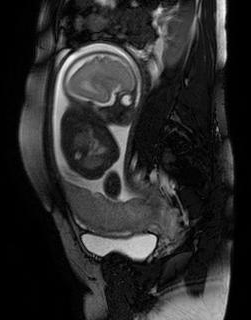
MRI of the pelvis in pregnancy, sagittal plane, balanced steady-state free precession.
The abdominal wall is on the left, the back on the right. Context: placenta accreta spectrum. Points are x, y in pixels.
Fetal brain: (104, 82).
Fetal face or neck: (107, 115).
Fetal trunk: (80, 144).
Subcutaneous fat: (35, 145) and (213, 290).
Placenta: (121, 212).
Maternal bladder: (99, 246) and (138, 247).